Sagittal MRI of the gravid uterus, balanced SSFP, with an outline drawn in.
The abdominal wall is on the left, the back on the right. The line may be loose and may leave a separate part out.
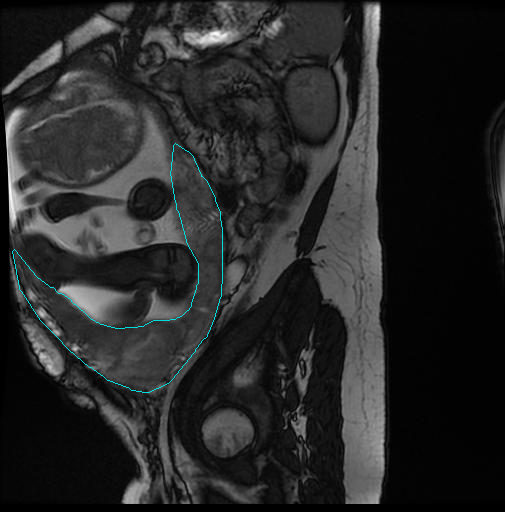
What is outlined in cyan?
The placental region of interest. It fills about 5% of the picture. It spans about 50% of the picture's height.